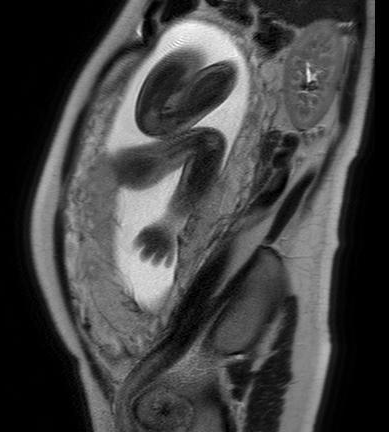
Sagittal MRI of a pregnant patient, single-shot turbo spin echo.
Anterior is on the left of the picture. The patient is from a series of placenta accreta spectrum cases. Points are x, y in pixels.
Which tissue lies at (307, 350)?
Subcutaneous fat.
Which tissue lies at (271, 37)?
Maternal bowel.
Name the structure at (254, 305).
Gluteal muscle.
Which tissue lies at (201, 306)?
Hip bone.
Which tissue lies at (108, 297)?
Placenta.